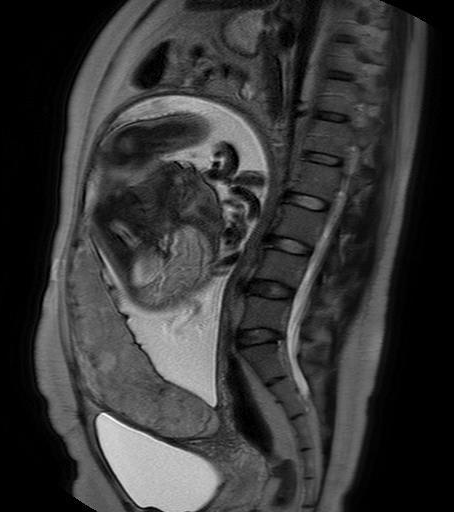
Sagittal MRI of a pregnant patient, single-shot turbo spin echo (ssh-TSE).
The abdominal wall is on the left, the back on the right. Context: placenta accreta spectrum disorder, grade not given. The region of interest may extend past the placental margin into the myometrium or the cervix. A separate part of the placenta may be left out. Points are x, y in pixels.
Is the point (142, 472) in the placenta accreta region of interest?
No, it is outside.
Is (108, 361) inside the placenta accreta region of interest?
Yes, it lies within the region.
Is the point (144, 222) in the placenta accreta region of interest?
No, it is outside.